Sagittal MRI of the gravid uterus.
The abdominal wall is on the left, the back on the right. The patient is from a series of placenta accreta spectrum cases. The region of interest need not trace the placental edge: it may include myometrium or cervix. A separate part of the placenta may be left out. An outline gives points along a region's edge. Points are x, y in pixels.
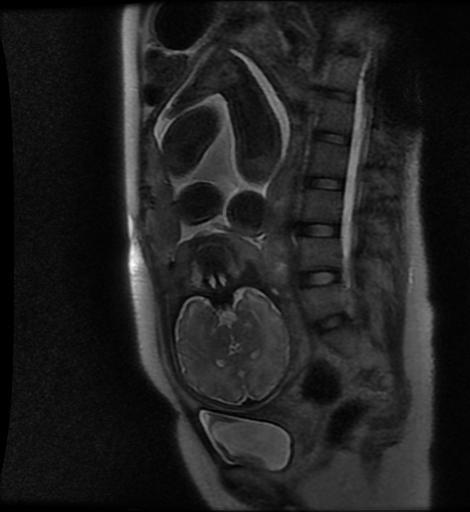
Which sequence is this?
Single-shot turbo spin echo (ssh-TSE).
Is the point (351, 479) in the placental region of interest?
No, it is outside.
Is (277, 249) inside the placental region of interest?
Yes.
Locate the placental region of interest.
Placental region of interest: outline 296,119 302,125 304,152 290,211 290,251 309,358 295,377 287,398 309,403 321,416 319,433 310,446 295,428 261,415 292,376 296,355 295,333 282,291 272,284 264,256 266,232 275,218 269,200 269,183 288,157 292,125.